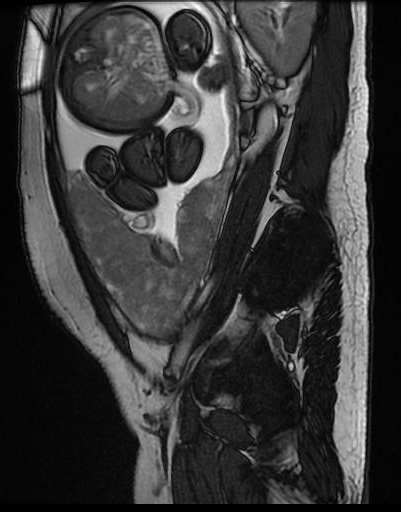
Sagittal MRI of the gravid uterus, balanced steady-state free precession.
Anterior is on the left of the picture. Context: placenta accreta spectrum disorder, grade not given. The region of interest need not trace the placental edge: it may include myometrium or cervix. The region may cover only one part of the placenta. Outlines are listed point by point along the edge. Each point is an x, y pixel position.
Region of interest for placenta accreta: outline 231,165 236,167 209,265 180,328 170,339 139,329 104,285 72,222 68,209 72,178 81,172 83,180 135,232 166,242 181,259 174,221 179,204 207,177.
From top to bottom the region covers roughly 35% of the picture.